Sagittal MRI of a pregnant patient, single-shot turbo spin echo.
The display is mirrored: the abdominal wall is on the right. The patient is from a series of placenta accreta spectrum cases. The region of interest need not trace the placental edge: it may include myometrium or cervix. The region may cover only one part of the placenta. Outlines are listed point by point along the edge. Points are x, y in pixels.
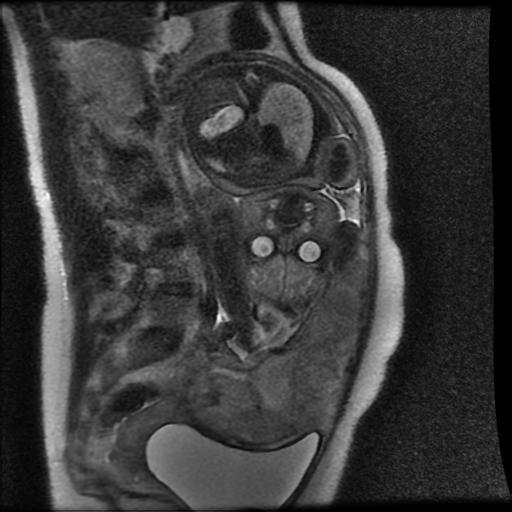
The placental region of interest is at most about 35% as thick as it is long. It takes up about 7% of the picture's area.
Placental region of interest: outline 366,251 329,287 284,349 240,359 222,347 189,375 185,406 195,423 218,440 261,442 321,426 335,414 370,304.